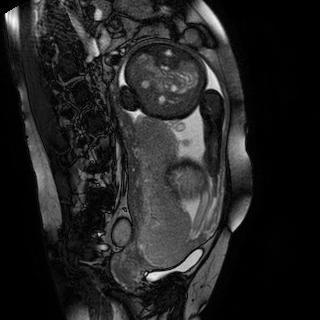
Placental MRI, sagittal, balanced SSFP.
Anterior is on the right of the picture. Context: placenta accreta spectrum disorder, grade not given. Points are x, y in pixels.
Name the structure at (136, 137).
Placenta.
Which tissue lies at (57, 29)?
Paraspinal muscle.
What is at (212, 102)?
Fetal limb.
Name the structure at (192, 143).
Amniotic fluid.
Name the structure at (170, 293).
Pubic bone.